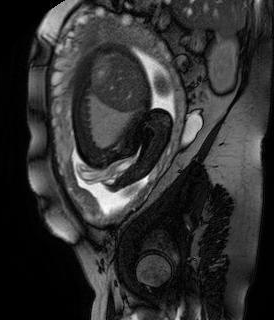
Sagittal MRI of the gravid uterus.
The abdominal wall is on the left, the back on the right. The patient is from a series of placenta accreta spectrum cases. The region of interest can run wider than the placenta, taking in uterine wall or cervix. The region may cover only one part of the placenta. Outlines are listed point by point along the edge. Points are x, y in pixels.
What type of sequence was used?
BTFE (balanced gradient echo).
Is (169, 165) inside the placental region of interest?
No, it lies outside the region.
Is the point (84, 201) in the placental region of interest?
Yes, it lies within the region.
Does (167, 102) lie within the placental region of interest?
No, it is outside.
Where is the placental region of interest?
Placental region of interest: outline 69,152 72,160 74,180 84,191 94,196 101,211 110,214 122,210 147,184 144,198 135,208 123,217 106,223 95,223 82,216 70,197 63,179 63,162.